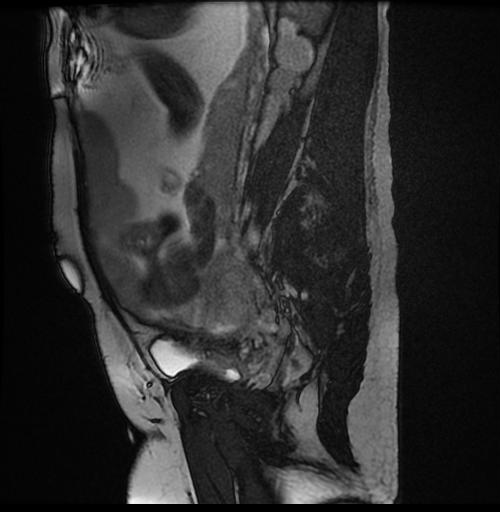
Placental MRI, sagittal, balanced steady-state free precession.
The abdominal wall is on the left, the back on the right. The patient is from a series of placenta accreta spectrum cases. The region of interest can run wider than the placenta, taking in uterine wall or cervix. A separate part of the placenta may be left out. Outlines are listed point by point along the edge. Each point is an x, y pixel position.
Position of the placenta accreta region of interest: outline (255, 45) (268, 71) (235, 212) (235, 234) (242, 256) (272, 292) (272, 331) (249, 342) (145, 322) (122, 304) (98, 259) (88, 223) (80, 142) (82, 115) (91, 113) (107, 130) (115, 172) (128, 187) (131, 204) (116, 226) (115, 240) (129, 261) (133, 293) (153, 315) (170, 318) (197, 296) (217, 245) (217, 204) (201, 179) (212, 100) (244, 53).
From top to bottom the region covers roughly 60% of the picture. It takes up about 8% of the picture's area.